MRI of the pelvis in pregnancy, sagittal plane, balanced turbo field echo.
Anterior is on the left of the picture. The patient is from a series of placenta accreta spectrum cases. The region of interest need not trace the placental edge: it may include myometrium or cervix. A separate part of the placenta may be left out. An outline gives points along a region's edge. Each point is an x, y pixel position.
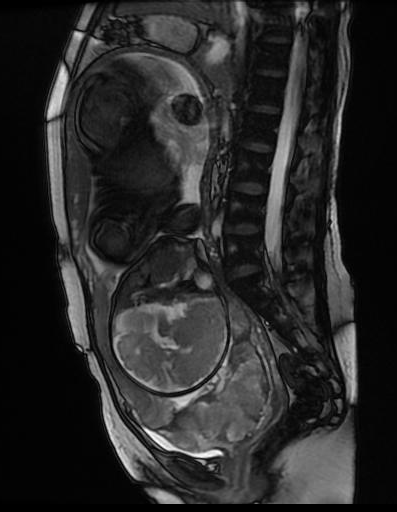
Placental region of interest: outline (100, 275) (106, 288) (105, 342) (117, 368) (141, 390) (178, 406) (216, 388) (232, 342) (228, 329) (232, 293) (243, 302) (261, 322) (283, 386) (285, 404) (274, 424) (246, 450) (237, 452) (222, 448) (181, 450) (150, 431) (122, 396) (101, 356) (92, 312).
The region takes up about 6% of the picture's area.